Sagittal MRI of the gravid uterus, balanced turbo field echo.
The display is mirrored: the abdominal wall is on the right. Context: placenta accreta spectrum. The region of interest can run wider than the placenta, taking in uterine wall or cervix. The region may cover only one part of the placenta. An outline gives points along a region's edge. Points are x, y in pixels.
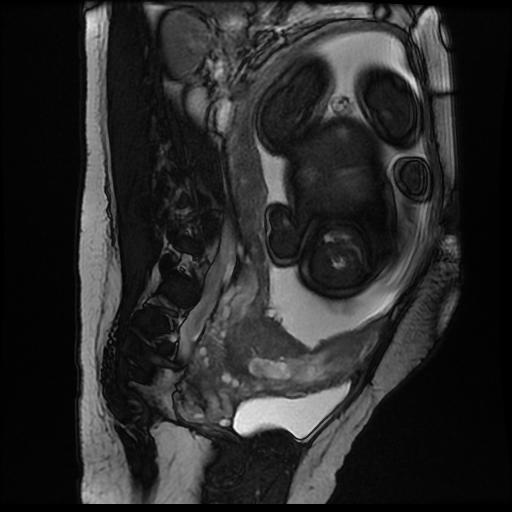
From top to bottom the placenta accreta region of interest covers roughly 70% of the picture.
Placenta accreta region of interest: outline 275,62 259,68 241,89 225,130 235,256 177,392 179,409 199,419 214,421 250,396 303,397 352,379 385,320 379,315 309,349 268,314 264,186 253,119 283,68.